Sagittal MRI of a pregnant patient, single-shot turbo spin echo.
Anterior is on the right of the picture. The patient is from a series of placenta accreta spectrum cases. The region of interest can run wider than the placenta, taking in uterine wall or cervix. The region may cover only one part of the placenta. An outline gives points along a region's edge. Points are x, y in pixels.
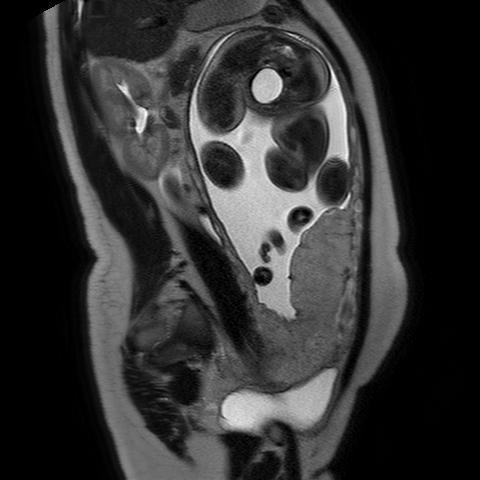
Placental region of interest: outline (337, 207) (327, 210) (305, 231) (292, 257) (292, 292) (299, 310) (295, 320) (288, 322) (263, 309) (249, 276) (235, 259) (235, 269) (262, 333) (258, 367) (261, 385) (284, 389) (306, 382) (334, 363) (346, 347) (355, 325) (364, 227) (354, 215).
The region spans about 40% of the picture's height. It takes up about 5% of the picture's area.